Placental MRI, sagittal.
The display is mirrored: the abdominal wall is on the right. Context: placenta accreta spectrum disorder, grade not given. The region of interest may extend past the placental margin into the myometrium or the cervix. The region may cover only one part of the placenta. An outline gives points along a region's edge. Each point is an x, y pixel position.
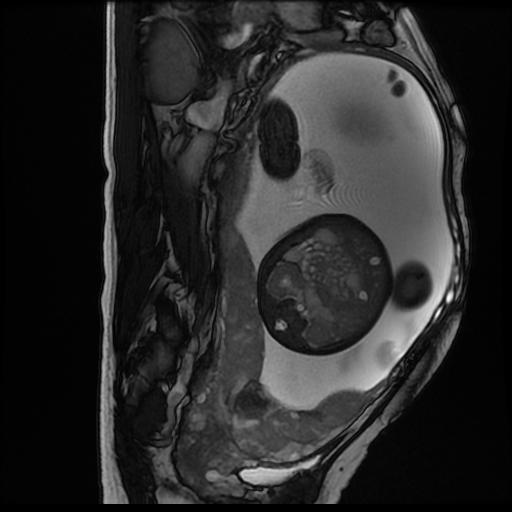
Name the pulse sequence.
BTFE (balanced gradient echo).
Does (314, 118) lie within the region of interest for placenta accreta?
No.
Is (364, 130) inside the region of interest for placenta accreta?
No, it is outside.
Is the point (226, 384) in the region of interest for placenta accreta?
Yes.
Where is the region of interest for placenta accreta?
Region of interest for placenta accreta: outline (247, 135) (232, 154) (222, 194) (223, 290) (210, 351) (196, 366) (180, 413) (174, 448) (180, 474) (298, 464) (362, 412) (387, 378) (376, 389) (338, 392) (300, 410) (281, 409) (264, 394) (252, 259) (232, 216) (243, 195).